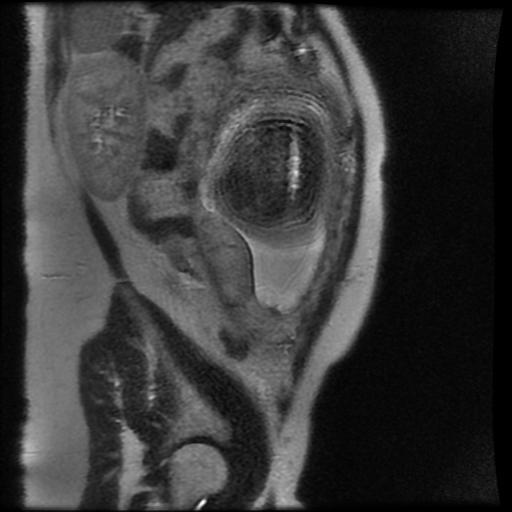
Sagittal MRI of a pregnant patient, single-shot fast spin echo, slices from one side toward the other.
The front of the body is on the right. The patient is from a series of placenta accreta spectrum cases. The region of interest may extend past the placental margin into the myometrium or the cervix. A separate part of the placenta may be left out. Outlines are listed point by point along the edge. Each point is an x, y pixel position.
Image 1: region of interest for placenta accreta, outline 197,203 196,236 214,291 229,319 257,341 286,343 313,317 312,295 308,291 288,312 274,311 257,300 253,251 239,234.
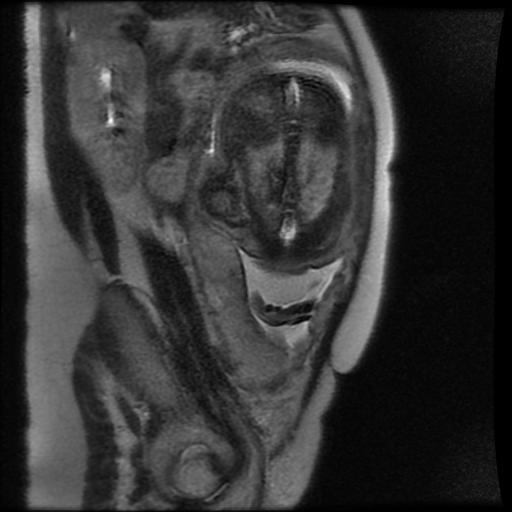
Image 2: region of interest, outline 198,157 184,187 184,222 194,287 215,347 229,370 252,386 276,384 308,355 342,298 349,273 344,263 314,313 308,337 288,352 277,349 251,319 232,240 199,222 195,207.
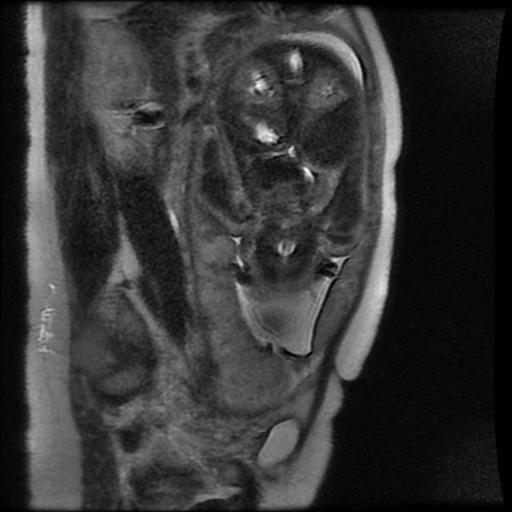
Image 3: region of interest, outline 188,191 194,298 215,400 220,408 243,415 273,409 298,393 344,327 367,248 355,252 342,268 313,332 310,352 300,360 287,359 256,344 247,332 231,284 234,245.
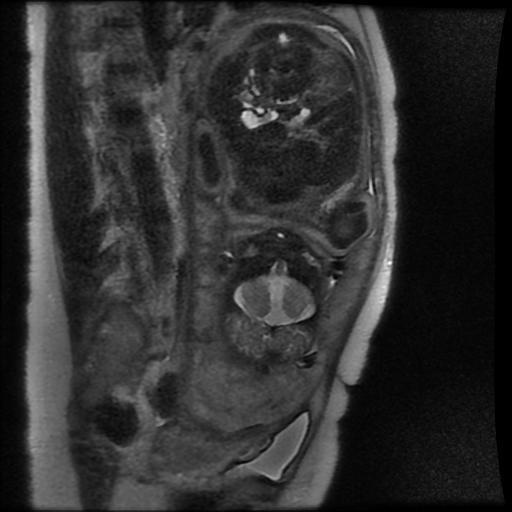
Image 4: region of interest, outline 189,188 193,323 183,356 179,396 207,440 236,443 280,428 311,399 360,287 370,241 360,244 348,261 309,360 294,369 236,362 226,346 212,278 221,213.
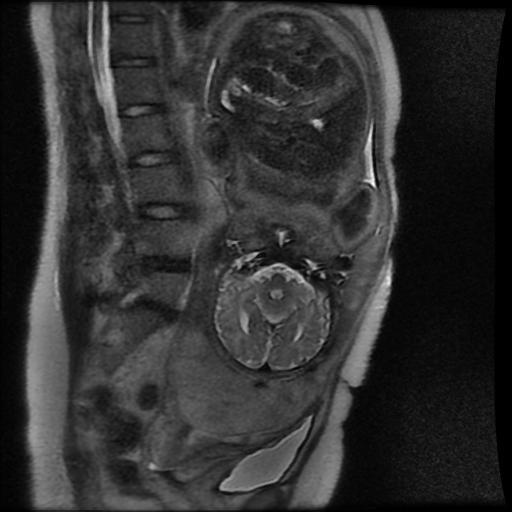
Image 5: region of interest, outline 383,229 355,260 326,360 279,383 253,382 242,376 213,344 207,311 217,261 215,238 206,245 195,265 184,315 167,355 160,414 154,425 154,461 171,464 177,473 189,478 279,436 316,406 382,263.
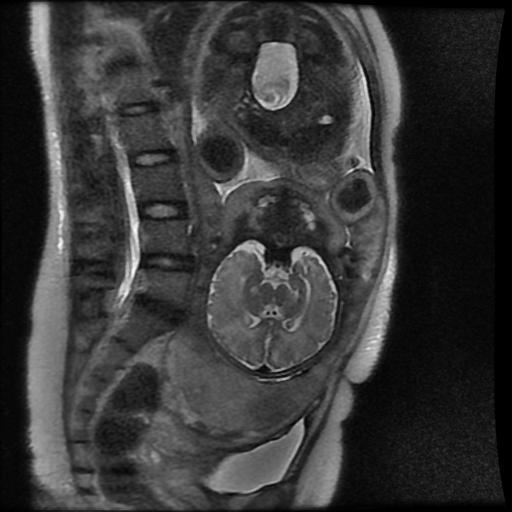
Image 6: region of interest, outline 198,167 192,283 167,350 162,393 195,434 223,442 269,436 293,422 323,385 362,312 380,259 386,208 356,228 355,281 342,326 312,369 280,383 256,383 228,369 209,341 203,300 218,204 216,184.
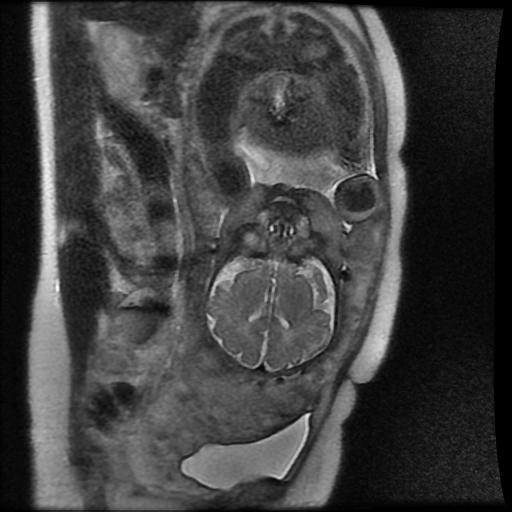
Image 7: region of interest, outline 186,129 190,265 169,367 171,387 177,414 192,443 245,441 290,425 331,382 357,326 379,246 366,223 351,235 335,325 317,357 278,383 240,373 212,342 204,312 205,276 219,229 218,204.
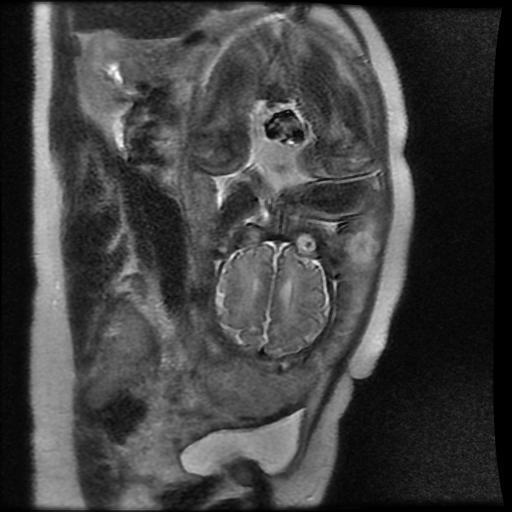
Image 8: region of interest, outline 183,165 183,195 196,263 192,377 198,401 213,421 256,422 290,412 337,357 357,321 385,221 380,203 346,221 339,232 337,303 327,337 281,372 239,356 224,343 212,299 212,177 196,175.
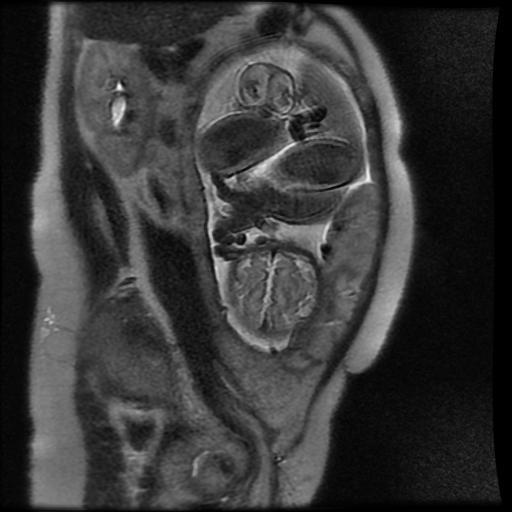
Image 9: region of interest, outline 185,149 191,222 214,335 259,414 287,421 303,410 321,361 339,340 363,284 378,214 376,186 362,187 336,209 329,226 316,310 287,352 268,356 244,345 217,312 206,253 205,206.
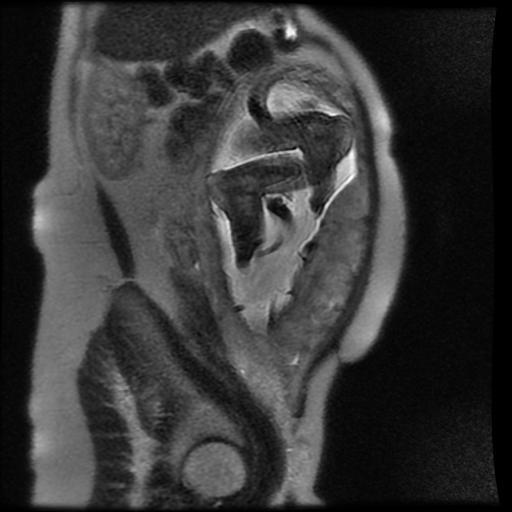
Image 10: region of interest, outline 364,176 346,187 327,214 300,288 273,336 296,354 325,342 351,281 366,225.